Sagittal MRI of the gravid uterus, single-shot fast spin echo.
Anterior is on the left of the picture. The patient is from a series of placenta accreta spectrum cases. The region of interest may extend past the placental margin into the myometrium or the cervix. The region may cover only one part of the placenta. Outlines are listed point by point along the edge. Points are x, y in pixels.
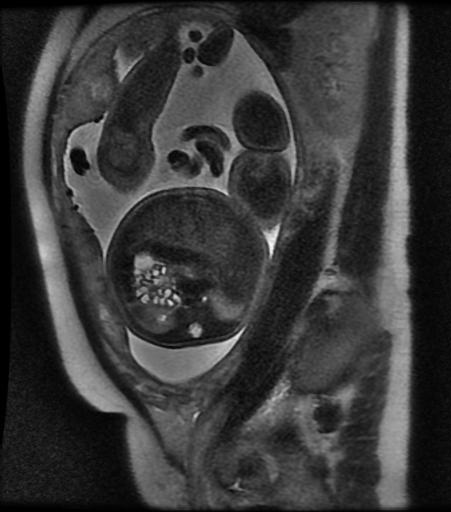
The region of interest for placenta accreta fills about 4% of the picture.
Region of interest for placenta accreta: outline 105,32 111,33 114,50 114,89 98,116 74,126 68,133 62,157 62,178 70,204 86,221 95,242 99,283 115,312 131,362 141,368 144,376 123,362 80,292 55,211 48,170 52,121 65,82.